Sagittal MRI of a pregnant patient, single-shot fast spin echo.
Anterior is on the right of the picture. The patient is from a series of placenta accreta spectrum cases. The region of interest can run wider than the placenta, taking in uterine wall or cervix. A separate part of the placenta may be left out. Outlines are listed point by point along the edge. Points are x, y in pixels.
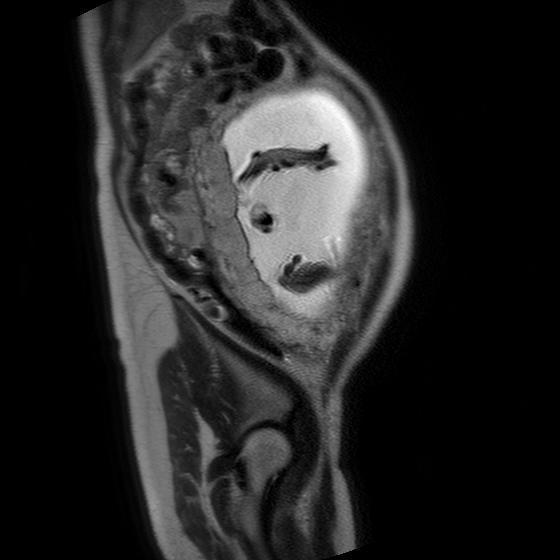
Placental region of interest: outline 205,130 195,149 197,187 230,303 281,339 307,348 329,345 339,331 335,320 302,319 274,311 269,286 259,279 247,238 235,218 235,190 226,158 219,141.
From top to bottom the region covers roughly 40% of the picture.